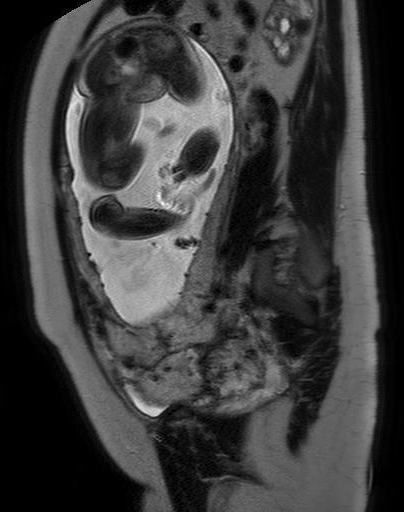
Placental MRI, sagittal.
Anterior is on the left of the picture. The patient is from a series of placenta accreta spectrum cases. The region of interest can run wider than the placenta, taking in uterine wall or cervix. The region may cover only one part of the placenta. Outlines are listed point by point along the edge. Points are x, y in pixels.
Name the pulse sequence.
Single-shot TSE.
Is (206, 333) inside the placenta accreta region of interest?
Yes.
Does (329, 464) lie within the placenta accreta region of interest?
No, it is outside.
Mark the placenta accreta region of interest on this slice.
Placenta accreta region of interest: outline 229,170 219,238 220,266 284,376 274,393 250,415 217,412 187,402 158,402 134,385 100,331 70,240 64,206 68,191 89,262 114,312 129,326 146,326 174,309 203,243 220,183.